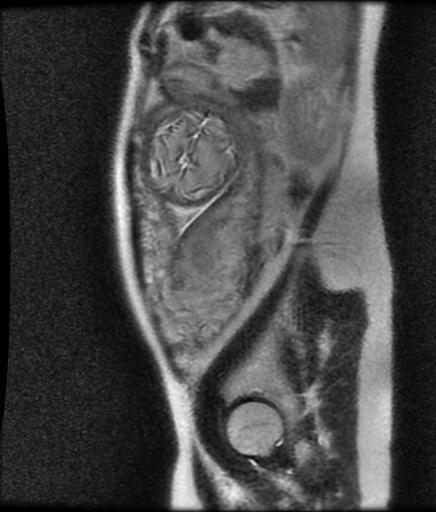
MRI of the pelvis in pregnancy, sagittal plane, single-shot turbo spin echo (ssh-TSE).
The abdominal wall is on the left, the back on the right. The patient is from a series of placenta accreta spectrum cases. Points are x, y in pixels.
{"maternal bowel": "(191, 28) and (264, 94)", "placenta": "(227, 210) and (204, 284)", "gluteal muscle": "(338, 390)", "femoral head": "(258, 418)", "subcutaneous fat": "(370, 426)"}